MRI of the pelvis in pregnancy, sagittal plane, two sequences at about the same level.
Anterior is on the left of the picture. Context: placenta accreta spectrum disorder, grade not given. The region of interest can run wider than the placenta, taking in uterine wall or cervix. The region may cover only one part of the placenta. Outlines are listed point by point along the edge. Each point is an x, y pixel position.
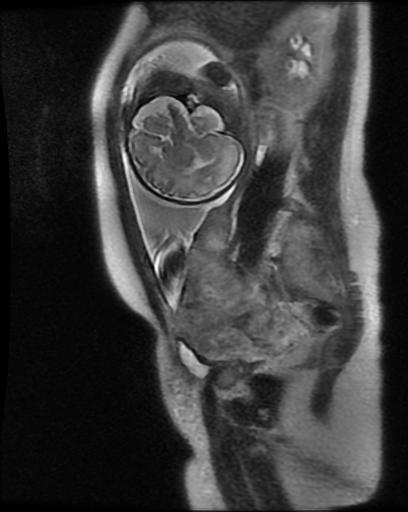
Image 1, single-shot turbo spin echo: placenta accreta region of interest, outline (227, 204) (229, 256) (258, 287) (264, 339) (255, 358) (206, 364) (177, 340) (177, 319) (195, 238) (208, 211).
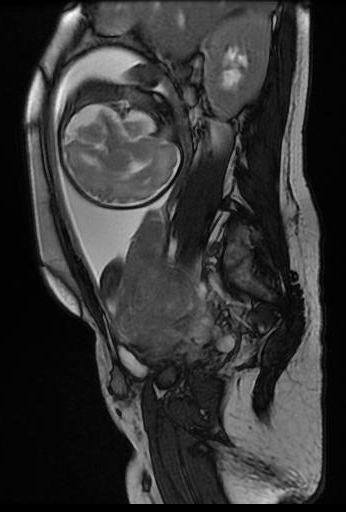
Image 2, balanced SSFP: region of interest, outline (151, 210) (166, 211) (162, 255) (200, 278) (212, 322) (199, 359) (168, 360) (157, 368) (112, 328) (132, 237).